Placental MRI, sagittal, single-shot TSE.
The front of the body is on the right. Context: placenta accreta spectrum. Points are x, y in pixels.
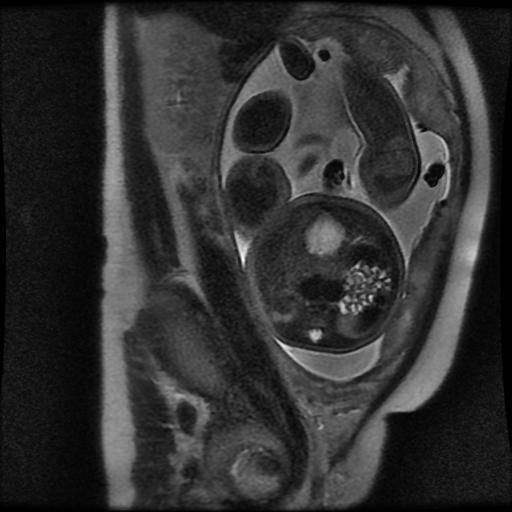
Maternal bowel: (245, 39).
Placenta: (428, 76).
Fetal limb: (264, 122) and (250, 199).
Amniotic fluid: (345, 143).
Iliopsoas muscle: (220, 280) and (239, 333).